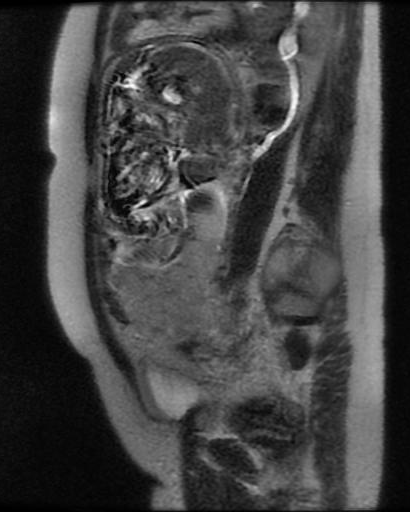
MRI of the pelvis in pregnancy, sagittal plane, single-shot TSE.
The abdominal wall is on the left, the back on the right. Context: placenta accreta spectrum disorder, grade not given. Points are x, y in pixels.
Maternal kidney: (308, 65).
Paraspinal muscle: (333, 106) and (326, 161).
Rectum or sigmoid colon: (296, 345).
Placenta: (190, 347).
Subcutaneous fat: (361, 414) and (360, 461).